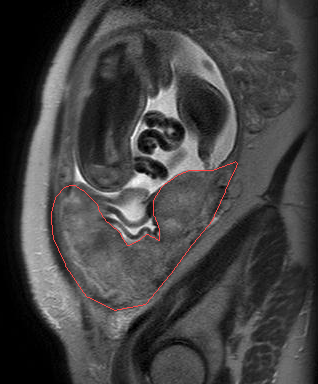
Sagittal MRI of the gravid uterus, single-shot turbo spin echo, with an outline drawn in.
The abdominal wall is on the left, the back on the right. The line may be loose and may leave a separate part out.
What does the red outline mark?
The placenta accreta region of interest. From top to bottom the region covers roughly 40% of the picture.